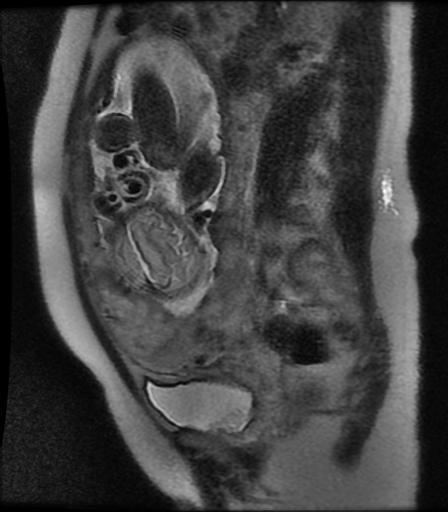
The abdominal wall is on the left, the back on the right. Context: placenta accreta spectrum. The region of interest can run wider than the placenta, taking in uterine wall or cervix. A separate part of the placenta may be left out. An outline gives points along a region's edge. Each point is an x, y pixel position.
MRI of the pelvis in pregnancy, sagittal plane, single-shot turbo spin echo (ssh-TSE).
Region of interest for placenta accreta: outline 230,107 237,108 251,185 258,340 217,378 153,372 122,350 82,271 70,182 75,138 84,118 92,216 106,262 141,300 174,310 183,319 202,306 216,275 210,213 222,189 226,158 221,119.
Measurements: From top to bottom the region covers roughly 55% of the picture. It fills about 9% of the picture.